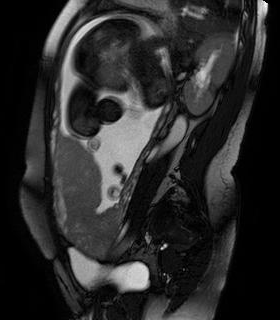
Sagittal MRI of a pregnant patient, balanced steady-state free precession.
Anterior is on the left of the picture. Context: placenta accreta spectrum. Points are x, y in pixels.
{"maternal kidney": "(196, 105)", "amniotic fluid": "(122, 144)", "iliopsoas muscle": "(150, 178)", "placenta": "(85, 214)", "maternal bladder": "(87, 273)", "pubic bone": "(129, 301)"}